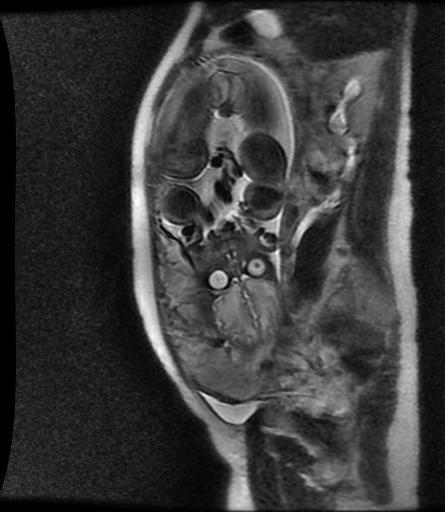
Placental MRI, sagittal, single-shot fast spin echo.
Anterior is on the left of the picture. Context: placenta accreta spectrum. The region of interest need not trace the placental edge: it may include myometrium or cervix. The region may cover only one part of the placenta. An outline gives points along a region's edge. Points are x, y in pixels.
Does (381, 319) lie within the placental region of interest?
No, it is outside.
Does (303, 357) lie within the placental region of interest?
Yes, it is inside.
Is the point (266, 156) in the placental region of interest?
No, it lies outside the region.
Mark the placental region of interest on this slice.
Placental region of interest: outline 152,228 181,246 195,277 198,302 212,328 228,354 252,366 262,367 272,360 280,343 285,324 282,257 288,246 288,288 294,317 332,342 342,368 345,402 329,410 276,395 234,399 201,390 173,353 161,316.